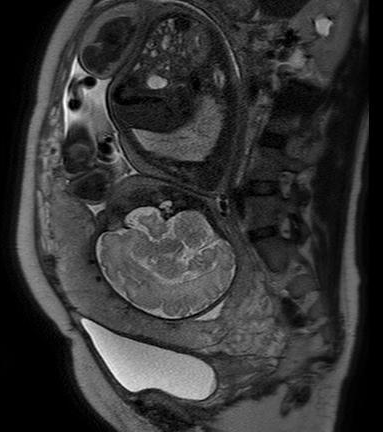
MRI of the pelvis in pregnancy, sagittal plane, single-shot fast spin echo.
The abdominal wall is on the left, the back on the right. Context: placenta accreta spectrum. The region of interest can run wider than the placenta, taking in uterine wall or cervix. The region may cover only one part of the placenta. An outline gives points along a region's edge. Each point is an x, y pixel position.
- The region of interest for placenta accreta fills about 8% of the picture.
- From top to bottom the region covers roughly 45% of the picture.
Position of the region of interest for placenta accreta: outline 55,169 64,191 92,219 88,252 96,276 116,301 143,316 219,323 240,275 231,224 269,288 282,326 282,353 241,356 159,345 120,335 73,310 53,284 40,246 36,212.